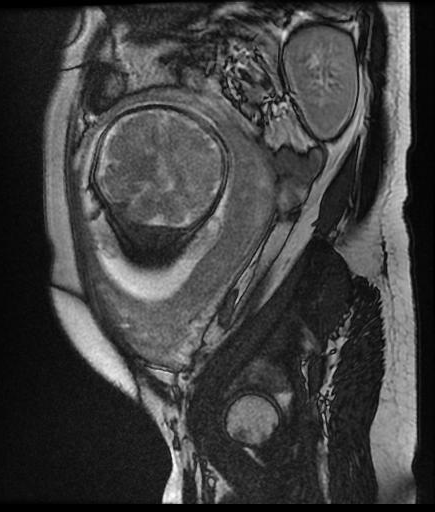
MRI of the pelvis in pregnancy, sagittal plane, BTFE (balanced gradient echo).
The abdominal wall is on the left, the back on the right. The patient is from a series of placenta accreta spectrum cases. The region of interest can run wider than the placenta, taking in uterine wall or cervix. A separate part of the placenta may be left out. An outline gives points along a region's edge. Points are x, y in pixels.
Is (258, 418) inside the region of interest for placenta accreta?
No, it lies outside the region.
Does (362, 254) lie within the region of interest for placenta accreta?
No.
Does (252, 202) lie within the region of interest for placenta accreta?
Yes, it is inside.
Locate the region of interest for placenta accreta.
Region of interest for placenta accreta: outline (160, 89) (211, 97) (245, 119) (265, 156) (274, 186) (274, 212) (262, 241) (226, 293) (204, 333) (203, 344) (192, 352) (185, 368) (176, 370) (139, 357) (107, 324) (94, 298) (87, 242) (87, 237) (100, 272) (119, 294) (137, 302) (158, 303) (179, 291) (220, 237) (233, 188) (233, 149) (220, 124) (198, 107) (177, 101) (139, 100) (114, 111) (113, 106) (131, 94).